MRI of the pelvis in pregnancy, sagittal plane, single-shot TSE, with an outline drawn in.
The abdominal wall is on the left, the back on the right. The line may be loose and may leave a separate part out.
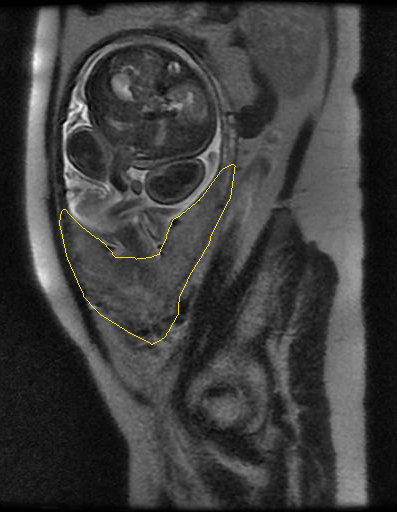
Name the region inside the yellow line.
The region of interest for placenta accreta. It fills about 5% of the picture.